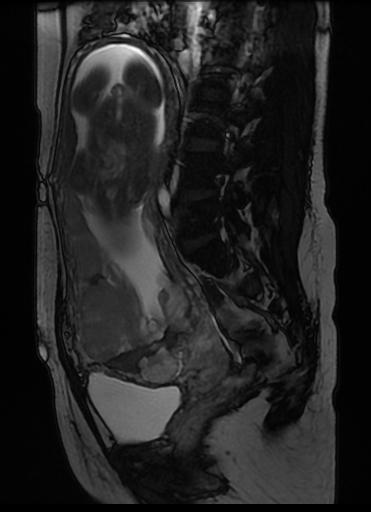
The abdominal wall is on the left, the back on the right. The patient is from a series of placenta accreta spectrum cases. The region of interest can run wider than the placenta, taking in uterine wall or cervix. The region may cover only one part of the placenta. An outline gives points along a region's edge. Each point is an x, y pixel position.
Sagittal MRI of the gravid uterus, balanced steady-state free precession.
The placenta accreta region of interest spans about 40% of the picture's height. It takes up about 10% of the picture's area.
Position of the placenta accreta region of interest: outline 61,190 76,198 85,222 124,271 147,333 160,337 166,319 157,279 165,272 143,197 156,194 176,252 233,363 211,393 190,397 172,386 146,388 95,370 82,380 63,329 66,276 53,196.